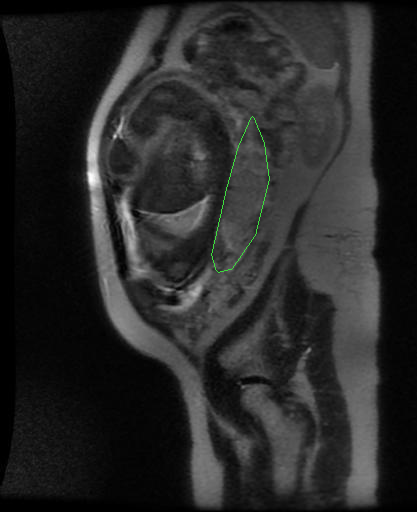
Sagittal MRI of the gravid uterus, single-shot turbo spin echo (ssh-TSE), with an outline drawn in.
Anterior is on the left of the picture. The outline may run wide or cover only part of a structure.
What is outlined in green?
The region of interest for placenta accreta. It spans about 30% of the picture's height. At its thickest the region measures about 25% of its long extent.